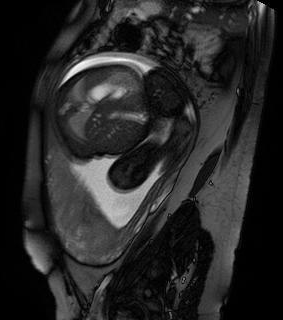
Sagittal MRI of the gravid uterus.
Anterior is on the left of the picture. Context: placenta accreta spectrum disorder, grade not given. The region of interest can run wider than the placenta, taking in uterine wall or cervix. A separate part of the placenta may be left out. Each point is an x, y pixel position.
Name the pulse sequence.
Balanced steady-state free precession.
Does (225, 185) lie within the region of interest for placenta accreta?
No, it lies outside the region.
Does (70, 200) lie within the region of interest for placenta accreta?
Yes.
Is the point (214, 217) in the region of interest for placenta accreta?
No, it is outside.